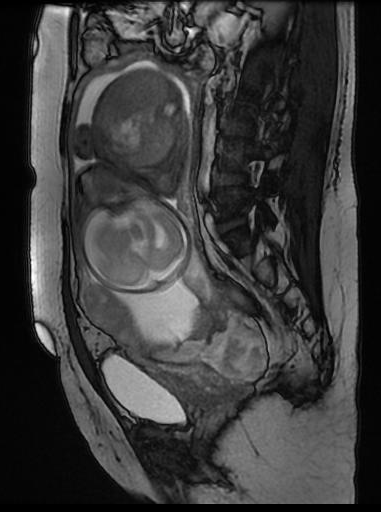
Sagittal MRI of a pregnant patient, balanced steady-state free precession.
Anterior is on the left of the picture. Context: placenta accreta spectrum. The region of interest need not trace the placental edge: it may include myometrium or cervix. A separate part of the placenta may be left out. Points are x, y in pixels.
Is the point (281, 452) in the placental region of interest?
No.
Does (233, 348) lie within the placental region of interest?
Yes, it is inside.